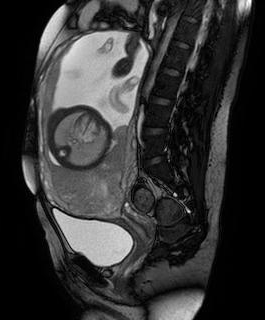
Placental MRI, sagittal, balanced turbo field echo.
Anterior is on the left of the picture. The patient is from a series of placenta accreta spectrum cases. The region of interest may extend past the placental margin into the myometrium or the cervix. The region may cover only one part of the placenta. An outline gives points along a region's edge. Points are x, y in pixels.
At its thickest the region of interest for placenta accreta measures about 35% of its long extent.
Position of the region of interest for placenta accreta: outline 125,125 135,128 137,151 137,169 126,199 149,220 155,235 148,244 117,224 76,217 53,205 40,178 42,157 67,171 86,172 101,167 119,142.